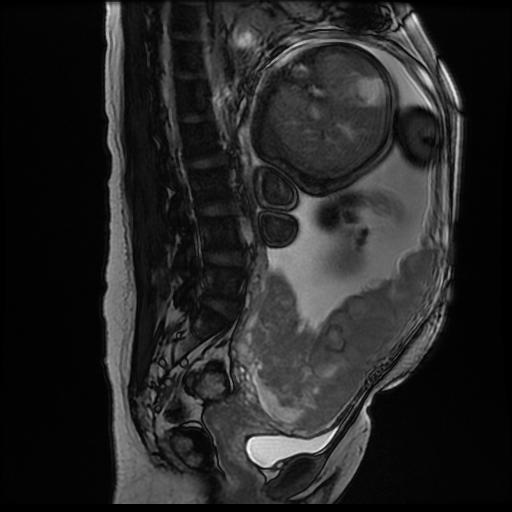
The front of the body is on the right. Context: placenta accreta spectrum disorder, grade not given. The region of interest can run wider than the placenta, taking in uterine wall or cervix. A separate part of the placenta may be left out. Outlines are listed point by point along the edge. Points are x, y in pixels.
MRI of the pelvis in pregnancy, sagittal plane, BTFE (balanced gradient echo).
Region of interest for placenta accreta: outline 256,243 230,342 235,389 205,409 204,421 228,445 242,445 248,434 309,438 326,429 370,368 389,360 425,315 441,275 427,246 405,258 394,281 349,297 322,327 297,333 294,297 276,271 265,269 264,246.
Measurements: The region takes up about 9% of the picture's area.